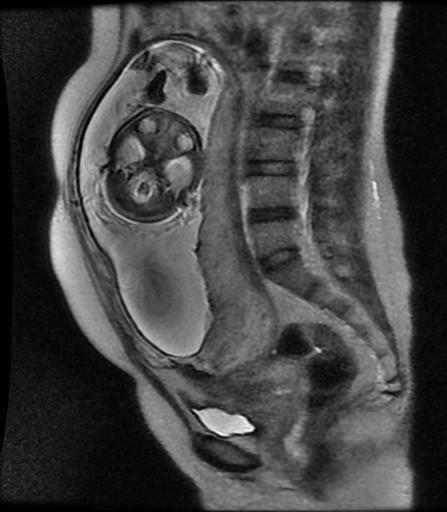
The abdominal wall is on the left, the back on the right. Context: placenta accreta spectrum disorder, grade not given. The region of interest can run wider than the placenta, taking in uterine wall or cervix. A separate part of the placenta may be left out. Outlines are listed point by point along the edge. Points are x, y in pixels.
Placental MRI, sagittal, single-shot turbo spin echo (ssh-TSE).
- From top to bottom the placenta accreta region of interest covers roughly 65% of the picture.
- It fills about 7% of the picture.
Placenta accreta region of interest: outline 231,73 238,96 231,155 239,226 243,244 267,286 273,314 274,340 254,366 291,366 291,391 280,406 255,407 226,399 183,370 143,354 115,313 102,283 102,257 132,327 150,347 169,358 189,360 209,339 217,312 204,281 201,228 212,136.